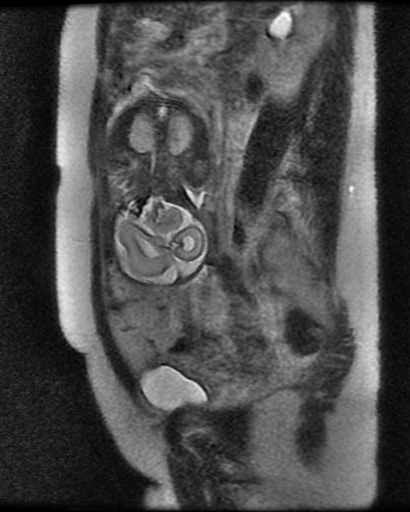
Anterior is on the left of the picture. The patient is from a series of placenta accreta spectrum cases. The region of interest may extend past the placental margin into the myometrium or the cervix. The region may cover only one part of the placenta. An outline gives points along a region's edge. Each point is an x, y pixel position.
MRI of the pelvis in pregnancy, sagittal plane, single-shot turbo spin echo.
The placental region of interest is at most about 45% as thick as it is long. It takes up about 4% of the picture's area.
Position of the placental region of interest: outline (211, 268) (233, 329) (254, 359) (251, 366) (210, 368) (144, 333) (122, 310) (113, 279) (113, 270) (137, 286) (171, 287) (199, 280).